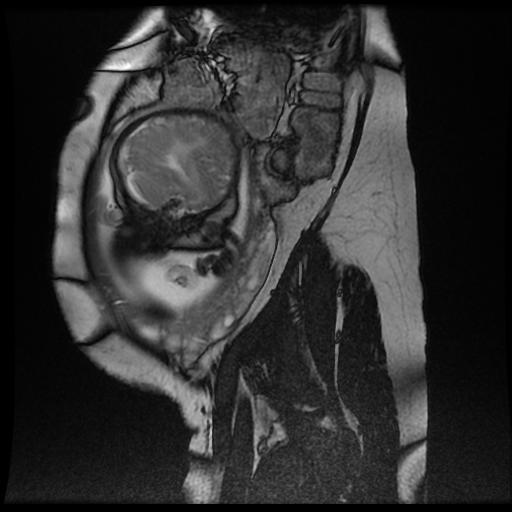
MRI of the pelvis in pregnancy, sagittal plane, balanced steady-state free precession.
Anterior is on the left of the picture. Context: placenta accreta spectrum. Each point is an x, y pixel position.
Maternal bowel: (203, 88).
Fetal brain: (160, 186).
Fetal face or neck: (148, 233).
Iliopsoas muscle: (273, 338).
Gluteal muscle: (363, 378).
Hip or thigh muscle: (327, 461) and (280, 467).